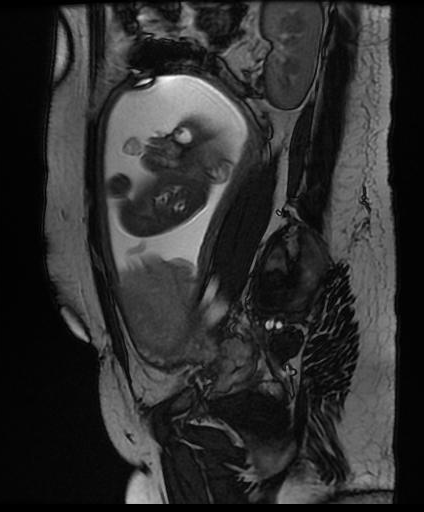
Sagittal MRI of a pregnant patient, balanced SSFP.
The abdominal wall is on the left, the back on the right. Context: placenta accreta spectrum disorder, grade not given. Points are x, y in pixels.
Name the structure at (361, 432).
Subcutaneous fat.
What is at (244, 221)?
Iliopsoas muscle.
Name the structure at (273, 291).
Hip bone.
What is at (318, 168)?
Paraspinal muscle.
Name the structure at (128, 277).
Placenta.